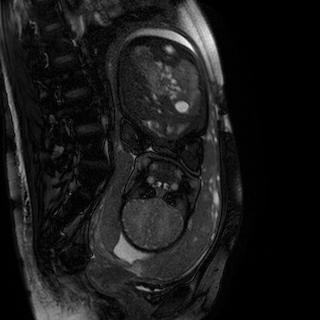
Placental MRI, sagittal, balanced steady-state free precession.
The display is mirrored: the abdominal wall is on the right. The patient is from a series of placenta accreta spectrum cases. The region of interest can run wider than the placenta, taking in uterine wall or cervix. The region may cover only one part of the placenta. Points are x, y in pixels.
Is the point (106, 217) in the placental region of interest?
Yes, it is inside.
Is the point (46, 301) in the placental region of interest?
No, it is outside.
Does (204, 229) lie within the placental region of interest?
Yes, it lies within the region.